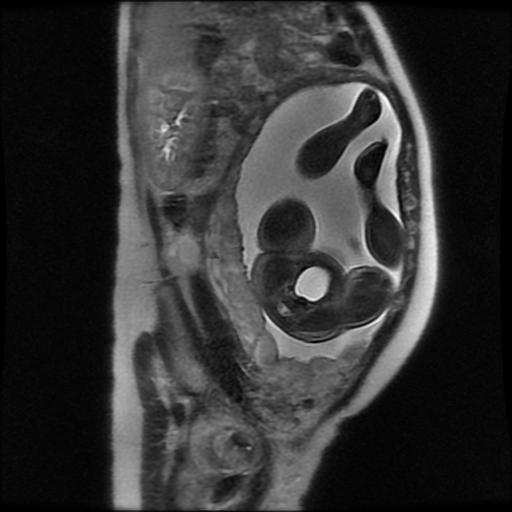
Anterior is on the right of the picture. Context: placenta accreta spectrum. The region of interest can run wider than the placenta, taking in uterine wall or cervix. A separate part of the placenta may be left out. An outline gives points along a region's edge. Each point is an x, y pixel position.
Sagittal MRI of the gravid uterus, single-shot fast spin echo.
Position of the region of interest for placenta accreta: outline (230, 170) (206, 228) (208, 268) (236, 332) (252, 396) (271, 419) (290, 428) (313, 418) (348, 385) (368, 345) (352, 344) (334, 359) (314, 355) (303, 364) (275, 358) (245, 278).
- The region takes up about 4% of the picture's area.